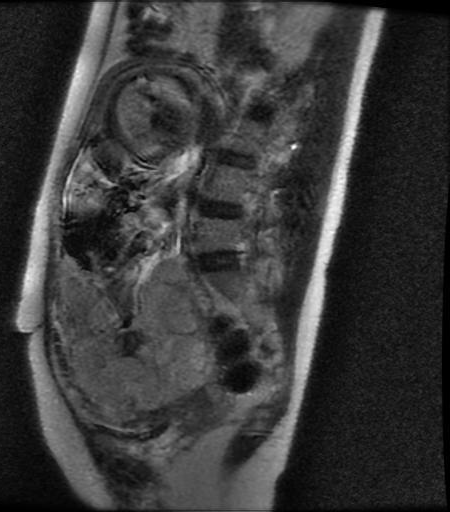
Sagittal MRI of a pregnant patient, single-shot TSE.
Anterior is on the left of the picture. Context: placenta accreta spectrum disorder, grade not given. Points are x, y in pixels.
Position of the paraspinal muscle: (322, 117) and (299, 199).
Position of the fetal brain: (166, 120).
Position of the fetal limb: (97, 233).
Position of the maternal vertebral body: (219, 233).
Position of the placenta: (126, 341).
Position of the rectum or sigmoid colon: (233, 345).
Position of the myometrium: (198, 404).
Position of the pubic bone: (125, 476).